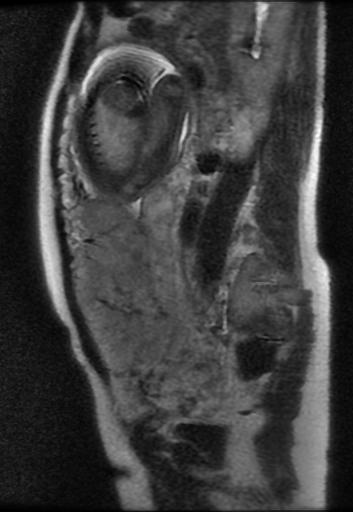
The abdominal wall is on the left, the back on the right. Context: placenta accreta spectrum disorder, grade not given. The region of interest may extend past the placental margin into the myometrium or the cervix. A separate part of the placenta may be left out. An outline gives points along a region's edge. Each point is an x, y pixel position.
Sagittal MRI of the gravid uterus, single-shot turbo spin echo.
Placenta accreta region of interest: outline (191, 131) (196, 168) (181, 215) (181, 250) (208, 332) (225, 342) (229, 363) (226, 392) (208, 411) (166, 410) (110, 372) (72, 276) (78, 260) (69, 230) (71, 213) (84, 200) (105, 199) (139, 220) (147, 193) (180, 162).
The region takes up about 14% of the picture's area.